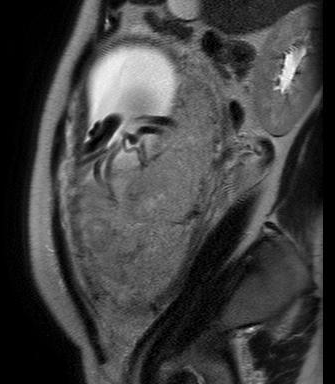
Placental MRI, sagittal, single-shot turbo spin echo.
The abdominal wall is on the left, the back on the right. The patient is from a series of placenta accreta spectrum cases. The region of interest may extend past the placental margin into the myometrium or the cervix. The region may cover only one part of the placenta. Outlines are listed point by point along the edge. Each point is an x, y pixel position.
Placenta accreta region of interest: outline (187, 60) (212, 70) (220, 103) (220, 143) (209, 210) (185, 262) (158, 300) (126, 308) (92, 290) (71, 259) (59, 207) (58, 167) (66, 156) (75, 181) (93, 185) (116, 204) (152, 166) (175, 124).
The region is at most about 40% as thick as it is long. It fills about 16% of the picture.